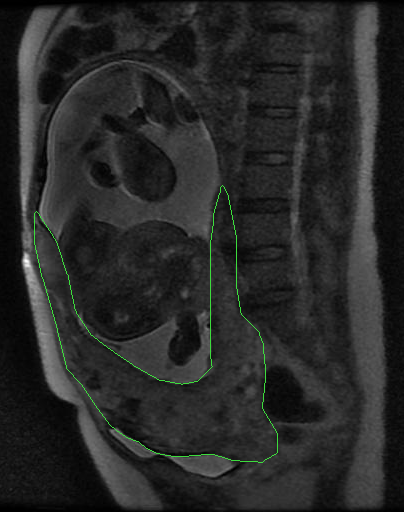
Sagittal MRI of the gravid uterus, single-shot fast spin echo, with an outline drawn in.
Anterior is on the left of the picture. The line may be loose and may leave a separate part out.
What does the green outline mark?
The region of interest for placenta accreta. It fills about 11% of the picture.